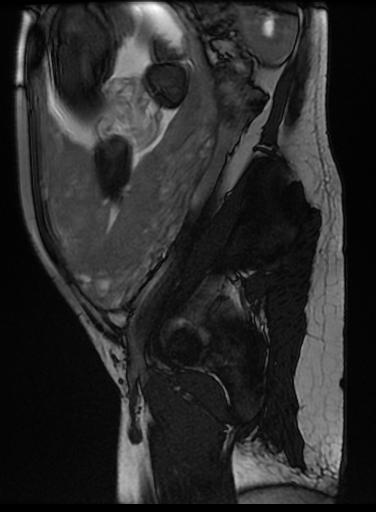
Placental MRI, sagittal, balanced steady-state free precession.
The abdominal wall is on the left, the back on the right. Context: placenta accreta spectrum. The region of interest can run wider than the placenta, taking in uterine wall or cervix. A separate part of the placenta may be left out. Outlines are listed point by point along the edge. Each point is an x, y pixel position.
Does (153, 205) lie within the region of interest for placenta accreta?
Yes, it lies within the region.
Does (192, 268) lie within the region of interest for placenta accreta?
No, it is outside.
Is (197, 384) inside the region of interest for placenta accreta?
No.
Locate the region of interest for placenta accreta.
Region of interest for placenta accreta: outline 189,35 205,45 218,122 212,146 165,258 127,307 100,308 80,291 44,227 41,148 59,140 90,153 107,208 106,237 138,163 184,103.